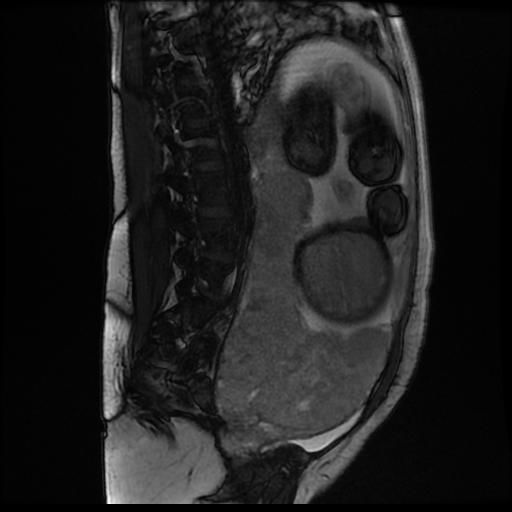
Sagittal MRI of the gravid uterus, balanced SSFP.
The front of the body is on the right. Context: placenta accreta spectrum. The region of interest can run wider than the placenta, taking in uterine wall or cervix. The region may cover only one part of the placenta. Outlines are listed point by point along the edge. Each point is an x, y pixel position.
Placental region of interest: outline (271, 76) (250, 121) (256, 224) (215, 392) (219, 442) (245, 454) (349, 420) (370, 397) (388, 349) (387, 329) (366, 327) (341, 339) (314, 332) (301, 315) (287, 268) (307, 185) (283, 165).
The region fills about 11% of the picture.